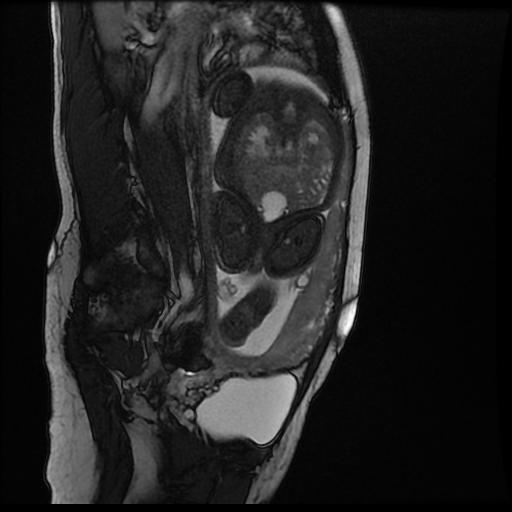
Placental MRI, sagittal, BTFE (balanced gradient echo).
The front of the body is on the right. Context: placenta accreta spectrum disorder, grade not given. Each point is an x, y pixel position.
Maternal kidney: (165, 83).
Paraspinal muscle: (107, 212).
Iliopsoas muscle: (178, 212).
Myometrium: (214, 350).
Gluteal muscle: (104, 404) and (116, 473).
Maternal bladder: (257, 411).